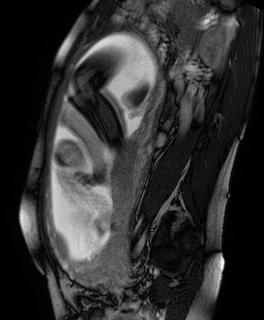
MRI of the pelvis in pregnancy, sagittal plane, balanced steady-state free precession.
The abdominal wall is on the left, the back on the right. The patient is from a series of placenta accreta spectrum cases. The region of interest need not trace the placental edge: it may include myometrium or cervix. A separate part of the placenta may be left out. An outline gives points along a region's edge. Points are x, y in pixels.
Region of interest for placenta accreta: outline 139,132 147,135 151,152 129,231 129,283 117,291 86,288 68,276 52,248 51,235 57,231 62,236 67,258 78,263 91,262 110,244 114,218 111,170 128,138.
- The region fills about 7% of the picture.
- It spans about 50% of the picture's height.